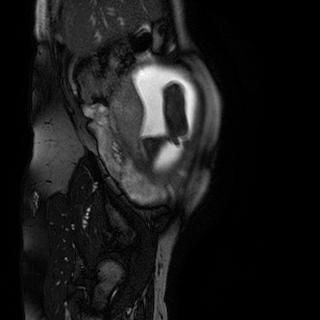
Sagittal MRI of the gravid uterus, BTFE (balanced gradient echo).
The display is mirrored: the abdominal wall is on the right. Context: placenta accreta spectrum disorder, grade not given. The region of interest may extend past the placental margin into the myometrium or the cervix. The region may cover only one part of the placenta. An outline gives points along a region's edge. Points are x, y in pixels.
- The placental region of interest takes up about 5% of the picture's area.
Position of the placental region of interest: outline 128,75 117,90 108,114 104,109 98,117 89,121 86,129 96,140 103,163 122,184 135,205 156,205 172,201 182,188 187,170 180,168 168,175 155,176 141,165 134,148 141,122 141,107.